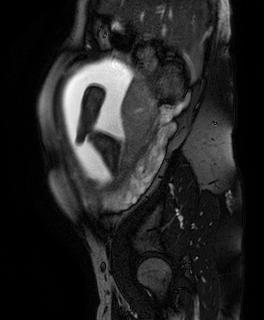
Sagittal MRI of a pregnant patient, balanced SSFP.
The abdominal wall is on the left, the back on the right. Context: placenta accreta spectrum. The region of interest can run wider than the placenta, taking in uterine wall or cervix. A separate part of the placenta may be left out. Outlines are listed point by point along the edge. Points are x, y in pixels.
Measurements: The region of interest for placenta accreta fills about 6% of the picture. At its thickest the region measures about 30% of its long extent.
Position of the region of interest for placenta accreta: outline 136,76 144,78 155,96 160,115 174,122 175,131 167,141 155,175 133,205 112,212 95,210 86,206 86,191 108,188 124,167 127,135 123,122 123,105 126,92.